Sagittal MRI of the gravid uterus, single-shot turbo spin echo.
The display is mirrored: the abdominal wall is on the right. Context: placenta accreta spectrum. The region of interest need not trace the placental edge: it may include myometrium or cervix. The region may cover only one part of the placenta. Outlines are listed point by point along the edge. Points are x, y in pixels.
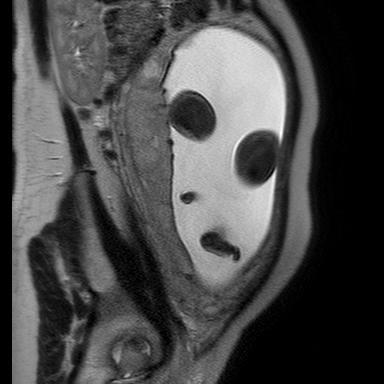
Measurements: From top to bottom the placental region of interest covers roughly 75% of the picture.
Placental region of interest: outline 183,24 168,30 131,72 119,92 111,125 120,171 168,301 202,318 219,315 222,306 197,282 173,226 171,160 159,87.